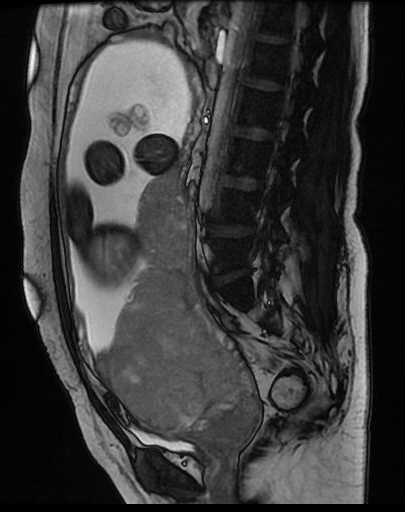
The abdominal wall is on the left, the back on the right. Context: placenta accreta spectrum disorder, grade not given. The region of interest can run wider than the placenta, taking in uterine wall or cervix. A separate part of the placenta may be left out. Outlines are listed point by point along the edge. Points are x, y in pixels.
MRI of the pelvis in pregnancy, sagittal plane, BTFE (balanced gradient echo).
Placenta accreta region of interest: outline (190, 155) (194, 263) (204, 300) (240, 347) (261, 408) (254, 437) (236, 447) (167, 440) (144, 430) (96, 375) (96, 359) (111, 346) (119, 312) (147, 268) (139, 242) (142, 194).
The region is at most about 45% as thick as it is long. It spans about 55% of the picture's height.